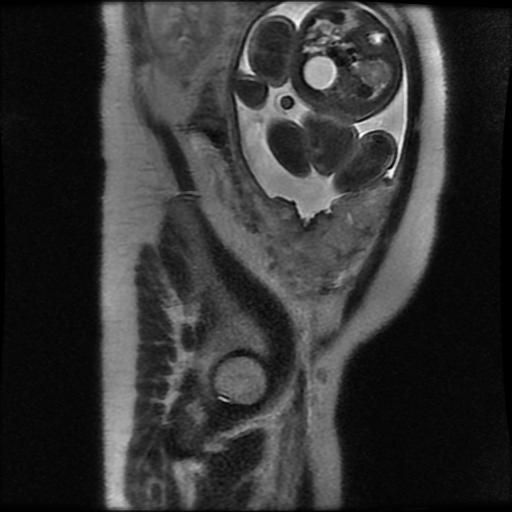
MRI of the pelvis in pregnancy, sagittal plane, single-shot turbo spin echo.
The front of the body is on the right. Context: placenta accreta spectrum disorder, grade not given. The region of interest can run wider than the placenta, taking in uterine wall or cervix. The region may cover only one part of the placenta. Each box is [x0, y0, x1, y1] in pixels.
- At its thickest the region of interest for placenta accreta measures about 45% of its long extent.
Region of interest for placenta accreta: box [253, 184, 392, 285].